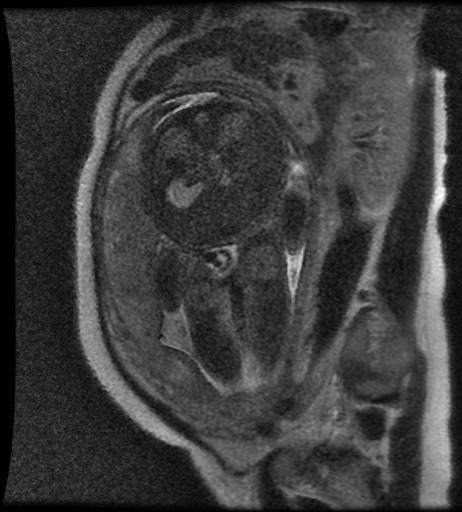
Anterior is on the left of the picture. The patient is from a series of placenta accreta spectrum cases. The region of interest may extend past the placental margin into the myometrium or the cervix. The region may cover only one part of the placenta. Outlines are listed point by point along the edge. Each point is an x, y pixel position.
Sagittal MRI of a pregnant patient, single-shot turbo spin echo.
The placenta accreta region of interest fills about 5% of the picture.
Position of the placenta accreta region of interest: outline 110,169 153,233 151,279 159,340 181,355 217,393 278,393 262,419 228,429 199,420 145,372 112,320 100,261.